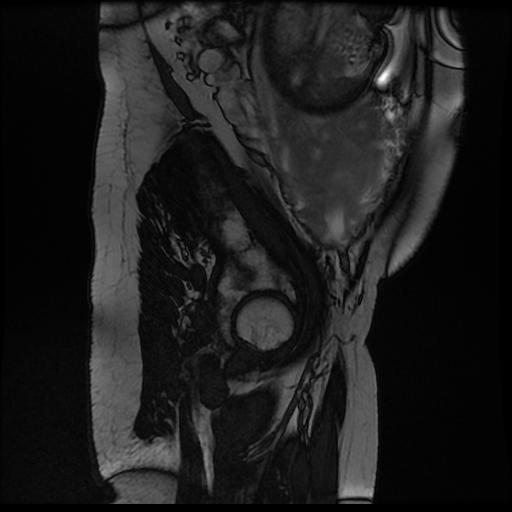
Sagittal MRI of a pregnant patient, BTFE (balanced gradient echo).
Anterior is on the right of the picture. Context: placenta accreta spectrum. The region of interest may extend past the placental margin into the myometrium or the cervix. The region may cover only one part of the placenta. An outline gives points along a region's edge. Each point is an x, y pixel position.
Placenta accreta region of interest: outline 253,74 269,151 292,209 320,241 349,241 394,168 404,123 397,107 373,92 332,122 313,123.
From top to bottom the region covers roughly 35% of the picture. It takes up about 6% of the picture's area.